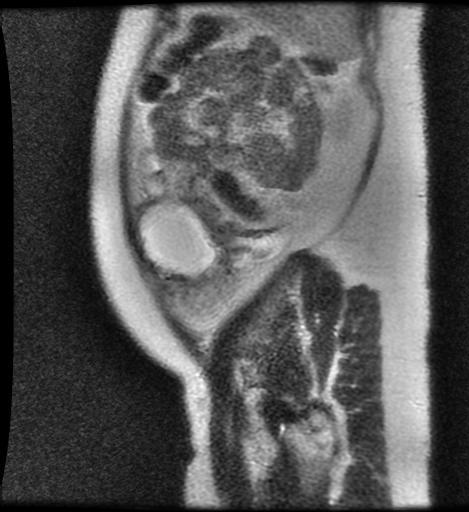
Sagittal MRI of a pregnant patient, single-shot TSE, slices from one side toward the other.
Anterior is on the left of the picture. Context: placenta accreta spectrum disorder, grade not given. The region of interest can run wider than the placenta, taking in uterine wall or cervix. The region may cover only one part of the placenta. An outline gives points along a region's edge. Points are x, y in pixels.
Image 1: region of interest for placenta accreta, outline (219, 251) (226, 257) (231, 294) (209, 309) (180, 306) (162, 275) (174, 272) (193, 277) (203, 272).
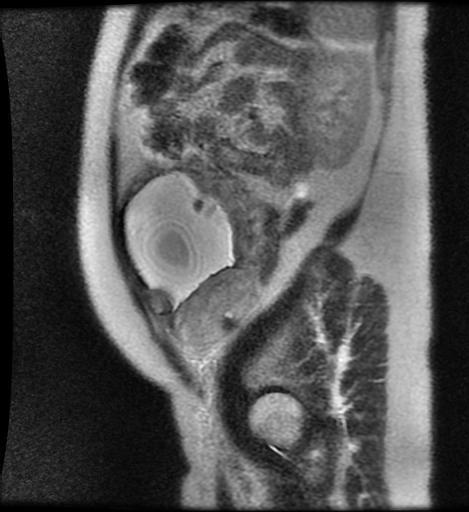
Image 2: region of interest, outline (228, 264) (247, 275) (255, 296) (242, 320) (229, 332) (215, 343) (186, 354) (149, 294) (159, 290) (171, 319) (213, 273).
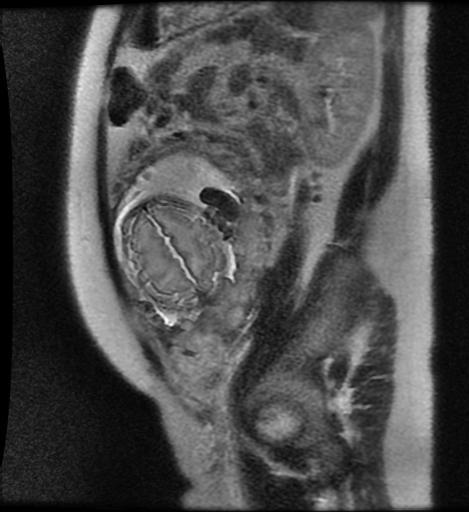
Image 3: region of interest, outline (248, 198) (256, 209) (267, 249) (256, 289) (213, 388) (179, 381) (138, 302) (152, 308) (168, 328) (176, 319) (204, 323) (204, 304) (221, 287) (234, 283) (240, 219).
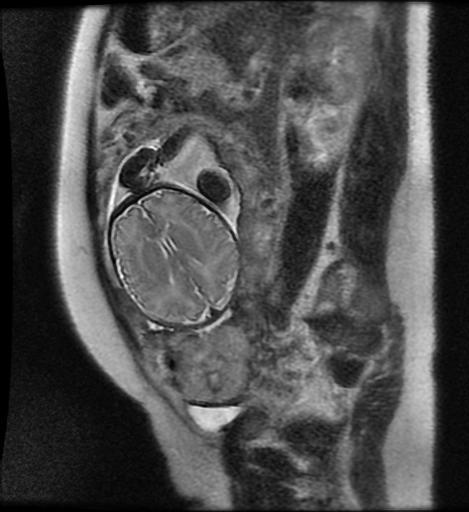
Image 4: region of interest, outline (218, 115) (249, 122) (272, 146) (282, 188) (282, 228) (268, 296) (266, 345) (243, 399) (211, 401) (176, 392) (120, 296) (161, 333) (185, 330) (206, 335) (231, 314) (241, 275) (241, 190) (209, 137).
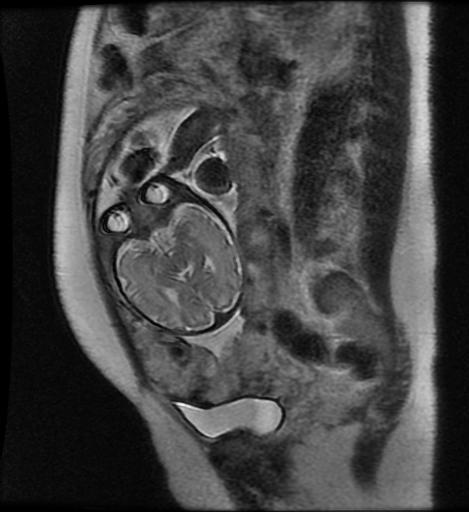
Image 5: region of interest, outline (239, 111) (259, 113) (273, 134) (272, 337) (311, 376) (291, 398) (248, 396) (202, 408) (164, 395) (144, 373) (114, 302) (151, 332) (184, 339) (223, 363) (240, 340) (246, 264) (227, 133).
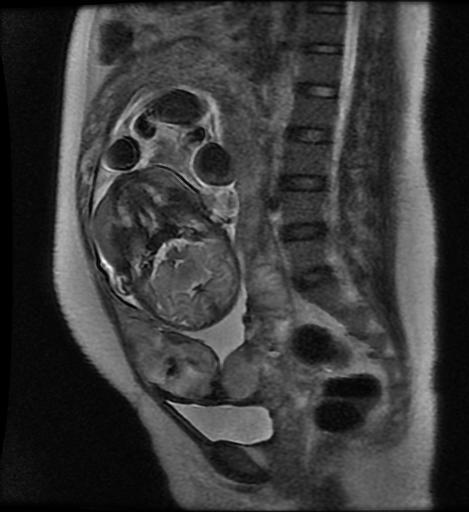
Image 6: region of interest, outline (228, 102) (237, 102) (263, 164) (267, 211) (294, 323) (290, 396) (239, 402) (182, 400) (160, 391) (142, 374) (130, 355) (111, 296) (186, 339) (205, 345) (218, 355) (220, 368) (242, 352) (250, 289) (236, 170) (227, 143) (229, 122) (224, 103).
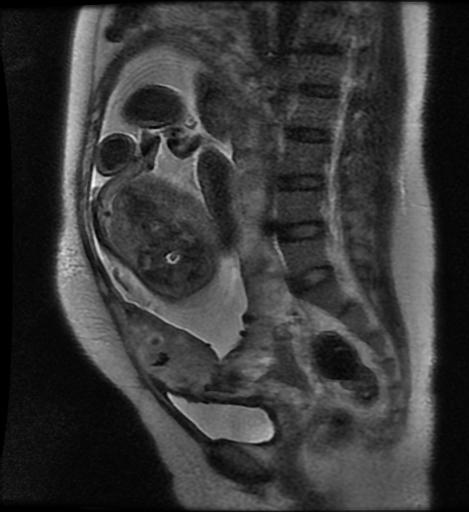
Image 7: region of interest, outline (226, 77) (262, 114) (274, 141) (270, 239) (313, 349) (313, 393) (293, 402) (267, 395) (206, 402) (159, 384) (128, 349) (121, 303) (199, 339) (224, 364) (245, 342) (250, 296).
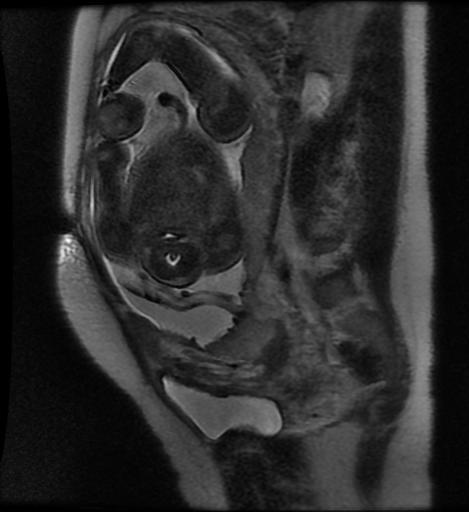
Image 8: region of interest, outline (224, 54) (260, 69) (283, 114) (287, 162) (271, 245) (304, 327) (329, 352) (329, 375) (302, 394) (279, 397) (188, 376) (167, 366) (133, 316) (204, 348) (236, 321) (245, 303) (246, 162) (255, 100).
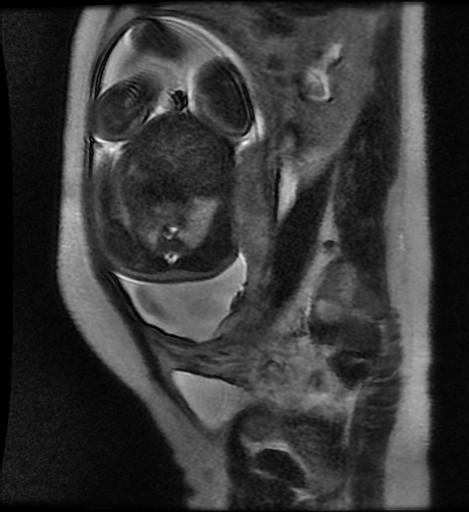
Image 9: region of interest, outline (254, 147) (277, 149) (277, 241) (271, 301) (245, 369) (203, 366) (173, 354) (145, 329) (163, 339) (201, 344) (221, 337) (240, 308) (246, 255) (239, 232) (239, 159).
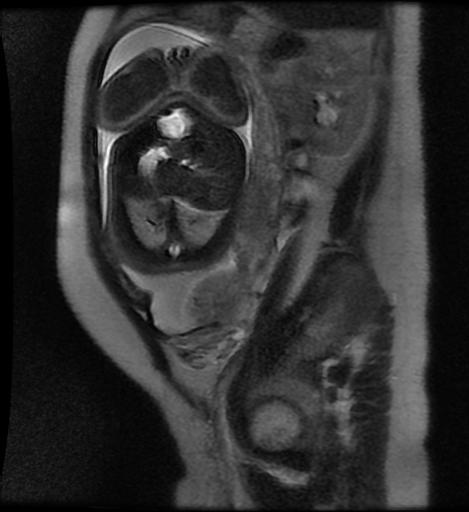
Image 10: region of interest, outline (253, 99) (265, 107) (280, 155) (276, 237) (258, 291) (236, 322) (209, 331) (178, 331) (189, 331) (204, 321) (194, 298) (241, 259) (255, 150).
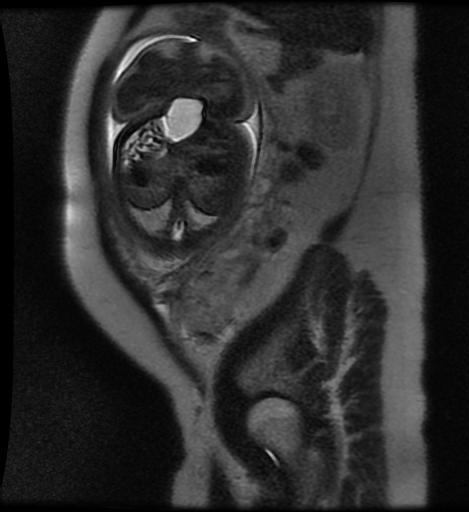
Image 11: region of interest, outline (259, 185) (252, 254) (228, 311) (201, 330) (184, 317) (191, 281).